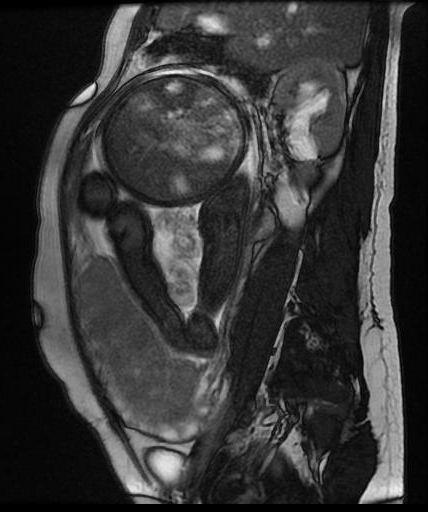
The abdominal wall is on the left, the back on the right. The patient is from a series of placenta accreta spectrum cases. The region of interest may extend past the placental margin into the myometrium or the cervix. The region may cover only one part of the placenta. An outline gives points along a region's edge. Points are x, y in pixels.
Sagittal MRI of a pregnant patient.
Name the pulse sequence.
Balanced steady-state free precession.
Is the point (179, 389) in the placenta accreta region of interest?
Yes, it is inside.
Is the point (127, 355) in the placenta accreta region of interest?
Yes, it lies within the region.
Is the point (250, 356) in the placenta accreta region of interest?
No, it lies outside the region.
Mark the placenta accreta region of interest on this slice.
Placenta accreta region of interest: outline (93, 257) (109, 258) (133, 305) (168, 345) (169, 358) (220, 362) (222, 380) (198, 437) (168, 441) (128, 427) (101, 388) (70, 287) (76, 268).